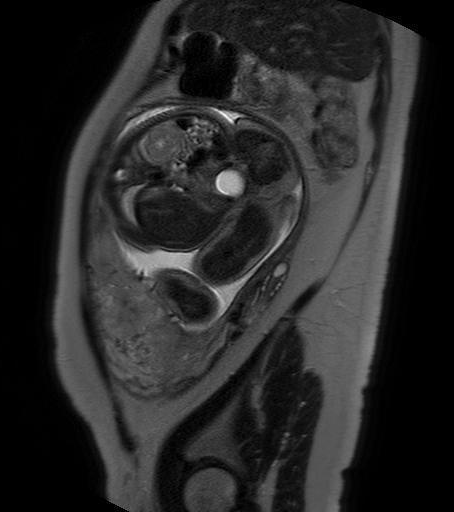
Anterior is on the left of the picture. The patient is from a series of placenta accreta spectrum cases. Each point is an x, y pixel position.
MRI of the pelvis in pregnancy, sagittal plane, single-shot TSE.
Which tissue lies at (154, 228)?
Fetal trunk.
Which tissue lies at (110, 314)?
Placenta.
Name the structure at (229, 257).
Fetal limb.
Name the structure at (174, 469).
Hip or thigh muscle.